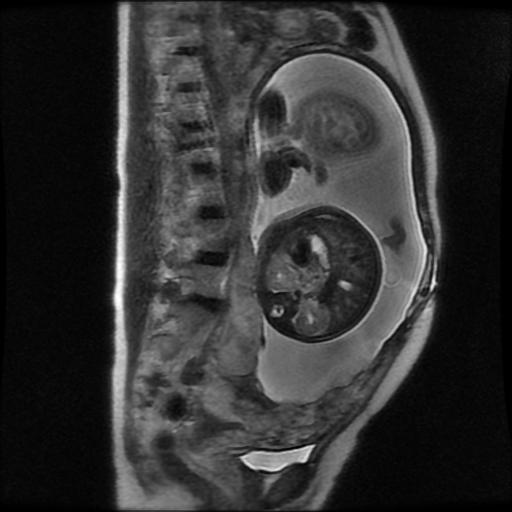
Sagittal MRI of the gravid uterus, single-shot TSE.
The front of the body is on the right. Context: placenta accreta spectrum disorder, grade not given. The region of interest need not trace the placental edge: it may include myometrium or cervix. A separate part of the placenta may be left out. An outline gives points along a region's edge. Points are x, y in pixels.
Measurements: From top to bottom the region of interest for placenta accreta covers roughly 60% of the picture.
Region of interest for placenta accreta: outline (250, 158) (246, 159) (226, 307) (213, 335) (209, 359) (177, 430) (189, 454) (200, 459) (317, 443) (321, 434) (340, 421) (382, 365) (394, 338) (355, 378) (317, 401) (294, 405) (265, 397) (255, 380) (261, 339) (248, 239) (256, 185) (254, 160).